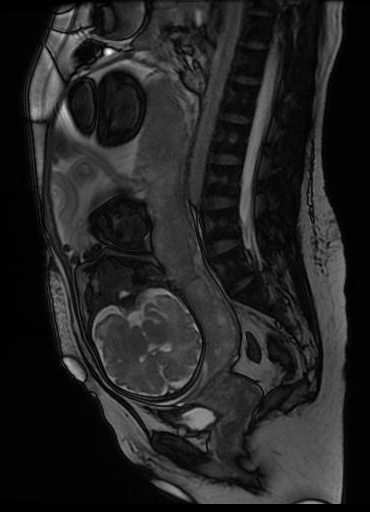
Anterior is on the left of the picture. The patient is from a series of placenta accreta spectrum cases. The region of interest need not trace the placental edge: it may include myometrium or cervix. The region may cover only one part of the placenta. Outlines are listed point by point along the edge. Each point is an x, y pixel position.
MRI of the pelvis in pregnancy, sagittal plane, balanced steady-state free precession.
The placental region of interest takes up about 8% of the picture's area. At its thickest the region measures about 15% of its long extent.
Position of the placental region of interest: outline (162, 73) (176, 73) (198, 96) (196, 128) (186, 161) (186, 201) (201, 255) (238, 323) (233, 370) (254, 381) (260, 390) (248, 409) (228, 414) (179, 399) (199, 385) (210, 356) (197, 302) (169, 270) (154, 240) (156, 217) (149, 209) (146, 185) (135, 170) (140, 128) (150, 105) (150, 75).